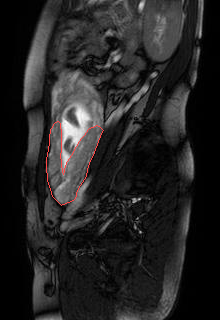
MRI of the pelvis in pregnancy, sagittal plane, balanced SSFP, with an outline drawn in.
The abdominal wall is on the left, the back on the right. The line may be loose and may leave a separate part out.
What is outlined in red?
The placental region of interest. From top to bottom the region covers roughly 25% of the picture.